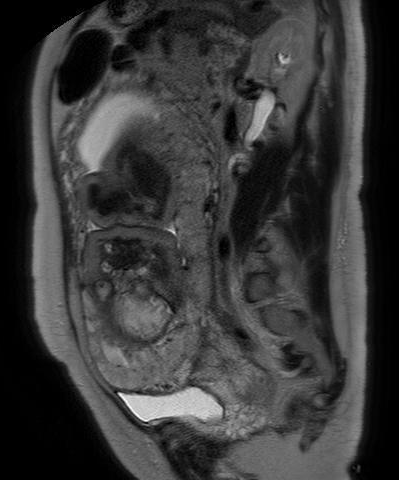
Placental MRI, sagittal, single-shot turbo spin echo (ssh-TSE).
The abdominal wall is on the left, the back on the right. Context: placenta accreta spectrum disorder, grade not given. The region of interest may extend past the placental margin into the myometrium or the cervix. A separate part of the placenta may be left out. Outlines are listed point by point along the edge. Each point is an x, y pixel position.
The placental region of interest spans about 65% of the picture's height. It fills about 8% of the picture.
Placental region of interest: outline (160, 86) (172, 88) (220, 141) (222, 177) (211, 244) (212, 316) (227, 337) (215, 365) (188, 386) (155, 395) (120, 391) (103, 377) (85, 347) (81, 286) (98, 323) (133, 347) (150, 347) (164, 338) (173, 317) (181, 312) (186, 267) (177, 232) (179, 170).